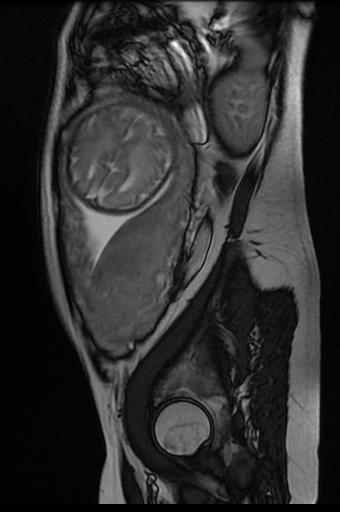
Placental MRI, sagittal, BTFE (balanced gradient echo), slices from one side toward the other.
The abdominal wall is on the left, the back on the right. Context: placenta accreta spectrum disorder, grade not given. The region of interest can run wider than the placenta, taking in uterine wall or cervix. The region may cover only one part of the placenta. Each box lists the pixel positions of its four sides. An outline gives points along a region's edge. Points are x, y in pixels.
Image 1: placenta accreta region of interest, outline (188, 170) (195, 176) (192, 203) (170, 302) (149, 336) (112, 357) (78, 314) (100, 255) (126, 222).
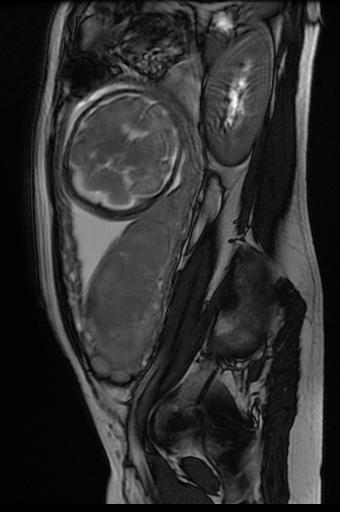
Image 2: region of interest, outline (185, 184) (198, 186) (193, 216) (153, 349) (129, 383) (109, 381) (92, 369) (81, 342) (90, 287) (130, 224).
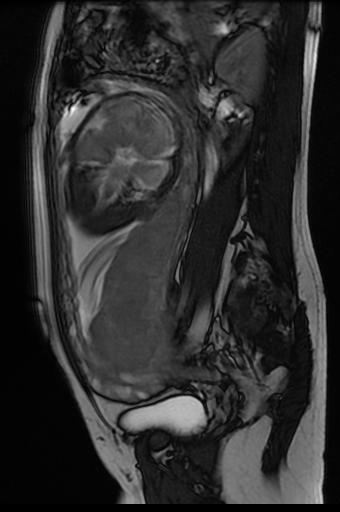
Image 3: region of interest, outline (185, 184) (196, 187) (173, 278) (176, 371) (165, 387) (139, 401) (102, 395) (76, 362) (94, 342) (91, 329) (103, 310) (108, 271) (131, 230) (153, 219).
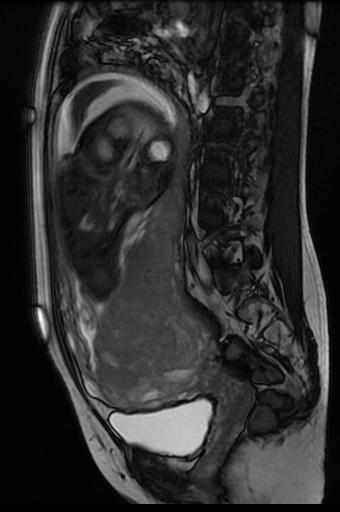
Image 4: region of interest, outline (174, 182) (186, 200) (185, 292) (214, 331) (219, 368) (191, 398) (134, 413) (117, 409) (104, 393) (95, 341) (129, 258).
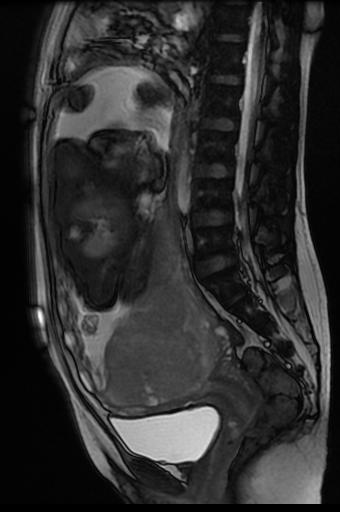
Image 5: region of interest, outline (173, 199) (188, 269) (229, 333) (238, 365) (263, 395) (242, 426) (213, 402) (122, 416) (99, 399) (107, 386) (109, 337) (132, 317) (148, 288) (155, 220).
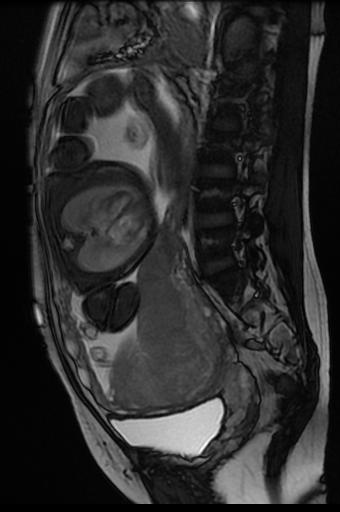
Image 6: region of interest, box left=112, top=219, right=231, bottom=416.
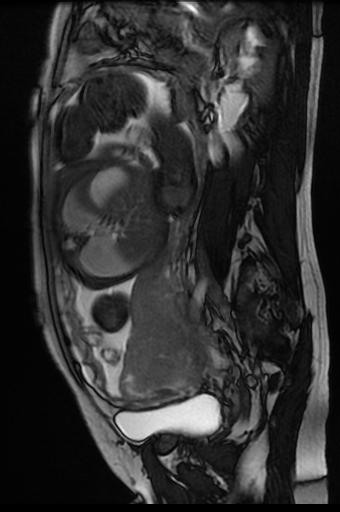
Image 7: region of interest, box left=121, top=223, right=209, bottom=411.